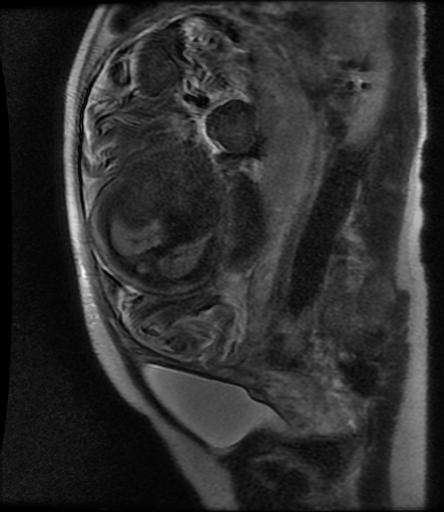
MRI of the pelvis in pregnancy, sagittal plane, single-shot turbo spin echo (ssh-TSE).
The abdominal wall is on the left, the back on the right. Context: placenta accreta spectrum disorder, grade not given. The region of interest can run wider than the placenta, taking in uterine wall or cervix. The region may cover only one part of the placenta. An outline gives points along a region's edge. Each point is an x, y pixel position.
- The placenta accreta region of interest is at most about 15% as thick as it is long.
Placenta accreta region of interest: outline (258, 27) (282, 41) (299, 73) (312, 109) (317, 147) (268, 346) (270, 367) (302, 371) (317, 380) (317, 393) (300, 405) (271, 402) (253, 389) (207, 373) (244, 351) (251, 282) (268, 242) (261, 178) (267, 130) (259, 115) (256, 77).